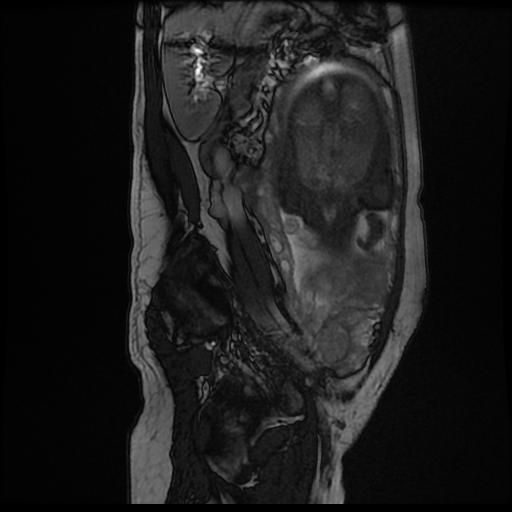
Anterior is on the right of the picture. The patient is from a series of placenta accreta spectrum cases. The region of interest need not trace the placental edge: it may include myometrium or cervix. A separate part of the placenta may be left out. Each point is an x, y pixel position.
MRI of the pelvis in pregnancy, sagittal plane.
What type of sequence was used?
Balanced steady-state free precession.
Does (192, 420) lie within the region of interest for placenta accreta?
No, it lies outside the region.
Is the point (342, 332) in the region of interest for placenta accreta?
Yes.
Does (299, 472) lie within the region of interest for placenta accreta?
No, it is outside.